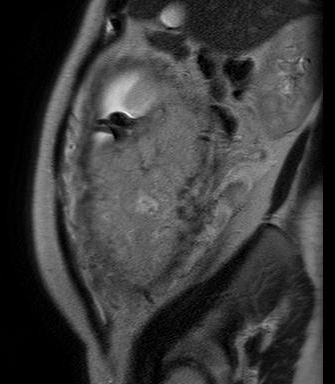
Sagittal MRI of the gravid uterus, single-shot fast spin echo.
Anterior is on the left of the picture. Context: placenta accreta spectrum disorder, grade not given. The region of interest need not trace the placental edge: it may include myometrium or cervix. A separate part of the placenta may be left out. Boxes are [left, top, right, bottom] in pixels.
The placental region of interest spans about 55% of the picture's height. It takes up about 16% of the picture's area.
Position of the placental region of interest: box [61, 68, 218, 287].